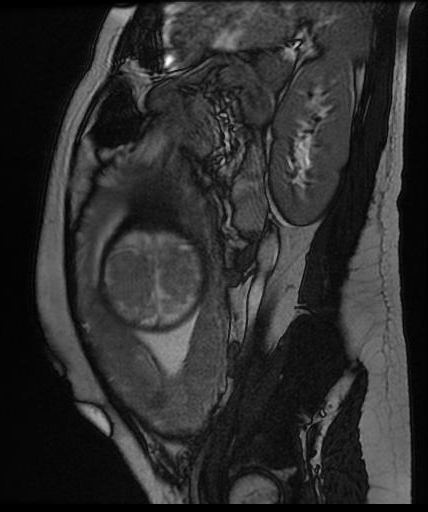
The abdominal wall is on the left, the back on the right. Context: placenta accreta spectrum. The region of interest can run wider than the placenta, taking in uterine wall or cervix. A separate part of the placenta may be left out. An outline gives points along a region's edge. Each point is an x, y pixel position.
Sagittal MRI of the gravid uterus, balanced steady-state free precession.
- The placenta accreta region of interest takes up about 5% of the picture's area.
Position of the placenta accreta region of interest: outline 90,284 167,380 182,370 212,292 225,317 223,372 220,396 200,431 188,438 159,432 128,408 81,325 83,287.